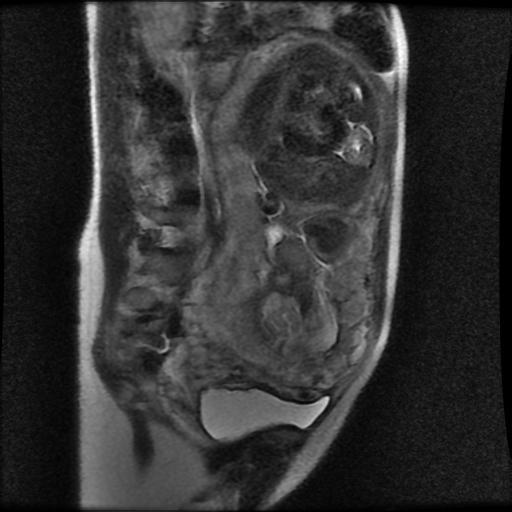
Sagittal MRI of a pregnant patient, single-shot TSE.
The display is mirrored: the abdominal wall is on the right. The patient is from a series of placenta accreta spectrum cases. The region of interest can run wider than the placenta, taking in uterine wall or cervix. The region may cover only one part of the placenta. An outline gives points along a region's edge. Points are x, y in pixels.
Measurements: From top to bottom the placental region of interest covers roughly 70% of the picture. It takes up about 9% of the picture's area.
Placental region of interest: outline (290, 32) (258, 49) (239, 67) (213, 115) (222, 216) (207, 262) (185, 296) (184, 323) (189, 335) (221, 352) (258, 386) (294, 401) (326, 393) (362, 354) (371, 324) (379, 238) (372, 196) (364, 209) (358, 240) (343, 264) (333, 268) (329, 282) (327, 295) (339, 315) (337, 338) (326, 353) (303, 363) (271, 355) (253, 335) (263, 220) (251, 162) (238, 150) (231, 133) (247, 91) (293, 45) (296, 39).